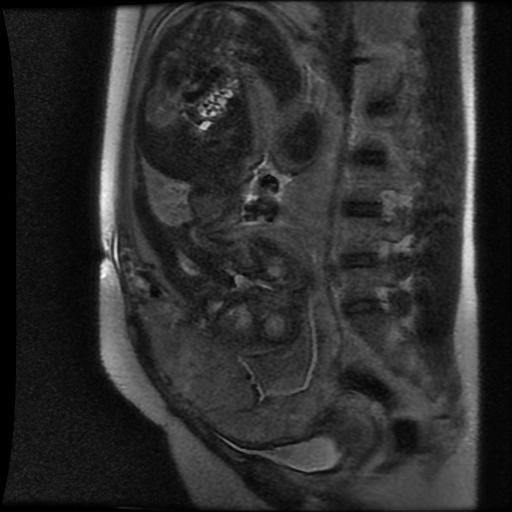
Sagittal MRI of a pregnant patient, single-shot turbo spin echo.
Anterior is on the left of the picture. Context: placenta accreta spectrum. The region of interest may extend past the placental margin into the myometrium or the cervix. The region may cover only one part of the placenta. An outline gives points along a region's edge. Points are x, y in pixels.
The placenta accreta region of interest takes up about 8% of the picture's area. From top to bottom the region covers roughly 65% of the picture.
Placenta accreta region of interest: outline (327, 113) (339, 114) (344, 126) (330, 182) (326, 245) (327, 288) (337, 317) (336, 374) (382, 432) (376, 449) (359, 452) (323, 431) (248, 449) (196, 413) (157, 368) (141, 327) (145, 300) (173, 304) (233, 351) (260, 397) (306, 387) (316, 341) (309, 260) (283, 204) (288, 188) (314, 170).